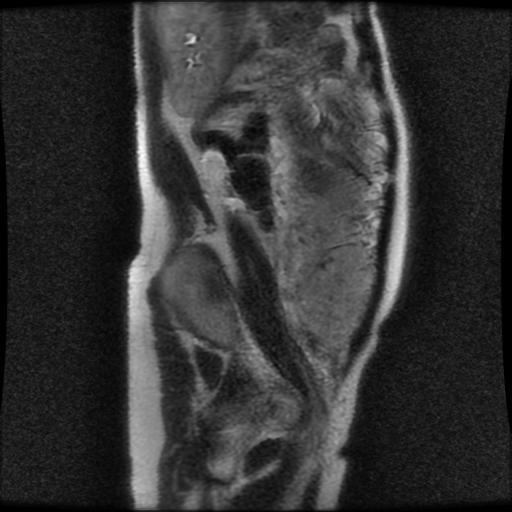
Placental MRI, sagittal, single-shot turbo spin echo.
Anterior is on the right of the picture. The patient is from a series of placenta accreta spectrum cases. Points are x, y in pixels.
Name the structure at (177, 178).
Paraspinal muscle.
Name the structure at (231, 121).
Maternal bowel.
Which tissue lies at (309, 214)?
Placenta.
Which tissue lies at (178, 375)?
Gluteal muscle.
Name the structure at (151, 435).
Subcutaneous fat.